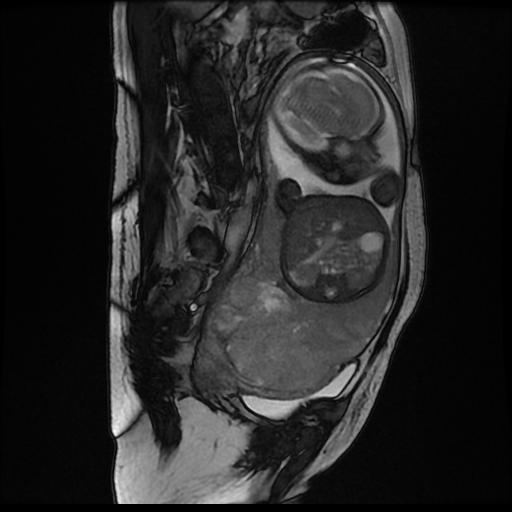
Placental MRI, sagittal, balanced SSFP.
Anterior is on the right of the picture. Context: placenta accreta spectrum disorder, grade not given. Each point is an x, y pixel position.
Position of the paraspinal muscle: (151, 100).
Position of the fetal brain: (355, 103).
Position of the iliopsoas muscle: (226, 173).
Position of the fetal limb: (389, 188).
Position of the fetal trunk: (370, 243).
Position of the placenta: (385, 292) and (320, 337).
Position of the gluteal muscle: (156, 381).